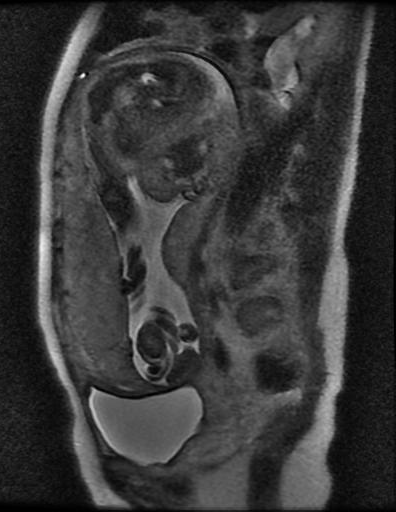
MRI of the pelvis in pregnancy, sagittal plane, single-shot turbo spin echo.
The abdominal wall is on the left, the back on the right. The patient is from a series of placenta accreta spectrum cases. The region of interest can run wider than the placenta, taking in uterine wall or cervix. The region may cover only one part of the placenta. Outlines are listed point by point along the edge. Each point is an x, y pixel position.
Position of the placental region of interest: outline 75,89 96,192 118,248 129,353 142,375 167,388 160,391 124,398 89,384 70,364 58,335 51,305 55,158 61,117.
The region spans about 60% of the picture's height. At its thickest the region measures about 25% of its long extent.